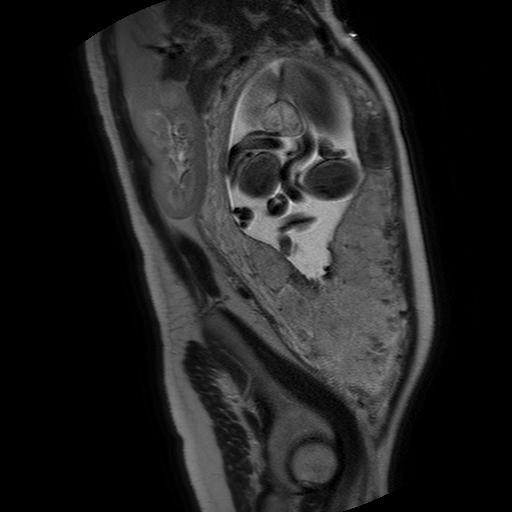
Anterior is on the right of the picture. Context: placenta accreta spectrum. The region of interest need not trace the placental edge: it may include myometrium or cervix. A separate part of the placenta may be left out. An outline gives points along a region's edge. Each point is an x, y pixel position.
MRI of the pelvis in pregnancy, sagittal plane, two sequences at about the same level.
Image 1, single-shot TSE: region of interest for placenta accreta, outline (382, 170) (364, 179) (339, 223) (335, 271) (324, 283) (299, 277) (277, 251) (245, 238) (285, 341) (305, 367) (357, 405) (378, 406) (392, 385) (408, 311) (391, 178).
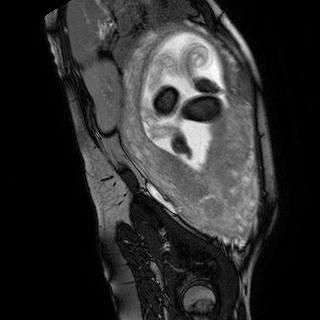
Image 2, balanced steady-state free precession: region of interest, outline (239, 101) (220, 115) (202, 168) (193, 169) (151, 147) (153, 176) (180, 217) (213, 235) (233, 240) (242, 239) (250, 229) (258, 197) (255, 139).